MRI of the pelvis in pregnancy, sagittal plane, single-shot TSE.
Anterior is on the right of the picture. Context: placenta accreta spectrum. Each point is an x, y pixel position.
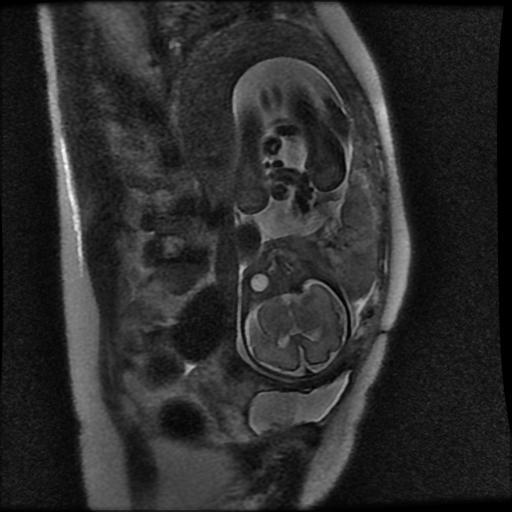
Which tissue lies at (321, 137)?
Fetal limb.
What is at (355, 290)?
Placenta.
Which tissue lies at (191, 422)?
Rectum or sigmoid colon.
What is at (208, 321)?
Maternal bowel.
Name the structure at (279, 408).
Maternal bladder.